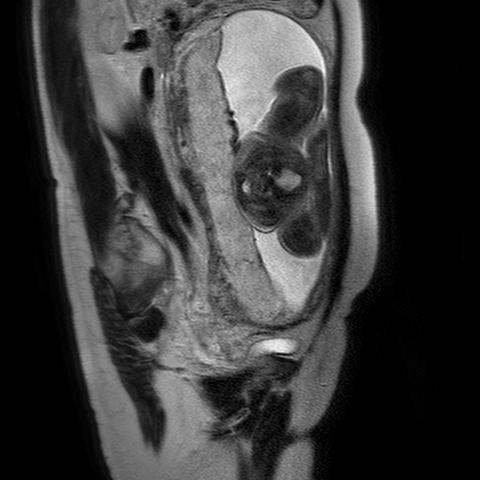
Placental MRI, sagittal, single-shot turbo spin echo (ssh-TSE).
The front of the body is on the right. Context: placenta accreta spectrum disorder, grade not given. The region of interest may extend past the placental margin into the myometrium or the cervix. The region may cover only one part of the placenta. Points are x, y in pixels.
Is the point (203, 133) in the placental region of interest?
Yes, it lies within the region.
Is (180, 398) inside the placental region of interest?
No, it lies outside the region.
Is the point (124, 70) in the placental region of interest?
No.